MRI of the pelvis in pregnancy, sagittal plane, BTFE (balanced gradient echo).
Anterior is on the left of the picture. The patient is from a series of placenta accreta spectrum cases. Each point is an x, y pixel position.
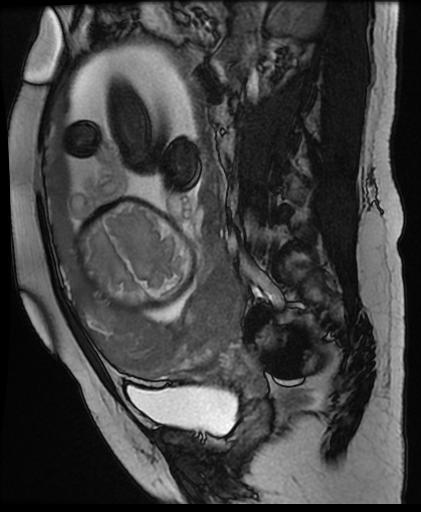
Position of the paraspinal muscle: (341, 59), (334, 156) and (334, 213).
Position of the fetal brain: (152, 258).
Position of the placenta: (214, 320).
Position of the gluteal muscle: (354, 336).
Position of the rectum or sigmoid colon: (299, 340).
Position of the subcutaneous fat: (305, 473).